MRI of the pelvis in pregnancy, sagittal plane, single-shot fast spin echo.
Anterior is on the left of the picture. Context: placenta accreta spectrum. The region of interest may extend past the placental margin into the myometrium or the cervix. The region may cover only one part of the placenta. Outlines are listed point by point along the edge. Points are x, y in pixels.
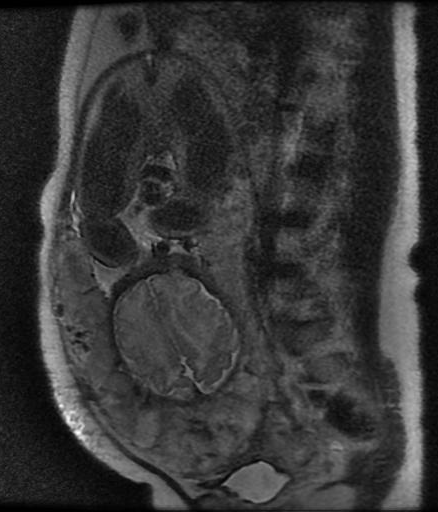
- The placenta accreta region of interest takes up about 11% of the picture's area.
Position of the placenta accreta region of interest: outline 238,182 248,197 251,226 245,263 274,339 276,392 260,439 242,464 208,479 192,479 135,450 87,395 61,318 59,262 71,231 89,257 105,302 114,357 125,377 145,397 164,406 217,400 241,369 244,337 237,309 211,271 201,244 207,225.